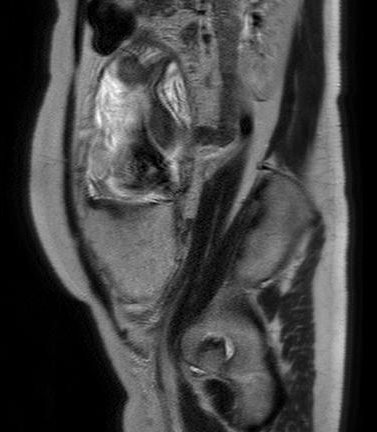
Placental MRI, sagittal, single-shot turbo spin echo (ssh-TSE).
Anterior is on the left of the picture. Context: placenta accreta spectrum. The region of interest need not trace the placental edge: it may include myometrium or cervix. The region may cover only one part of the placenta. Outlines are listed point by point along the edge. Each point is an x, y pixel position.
The placenta accreta region of interest spans about 25% of the picture's height.
Position of the placenta accreta region of interest: outline (172, 201) (177, 265) (162, 294) (144, 299) (124, 295) (85, 245) (77, 205) (132, 218).